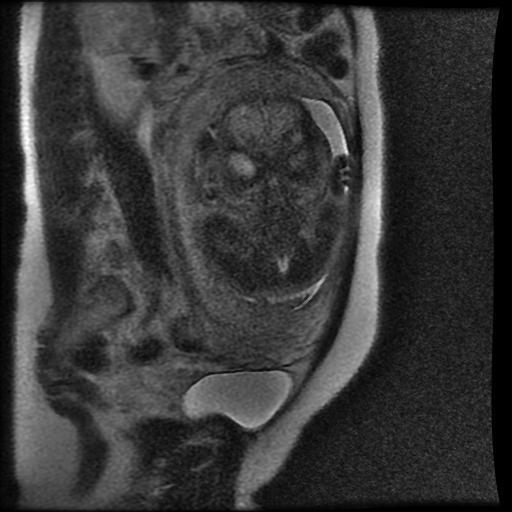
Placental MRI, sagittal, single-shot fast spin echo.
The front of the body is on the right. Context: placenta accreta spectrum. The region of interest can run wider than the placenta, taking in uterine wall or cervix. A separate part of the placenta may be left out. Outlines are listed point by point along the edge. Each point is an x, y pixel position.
Position of the placenta accreta region of interest: outline (269, 55) (234, 56) (198, 74) (157, 138) (161, 183) (202, 346) (218, 365) (234, 369) (298, 358) (312, 345) (314, 328) (288, 310) (240, 300) (201, 261) (193, 226) (194, 145) (208, 115) (230, 94) (268, 87) (341, 102) (338, 88) (303, 61).
At its thickest the region measures about 20% of its long extent. It takes up about 7% of the picture's area.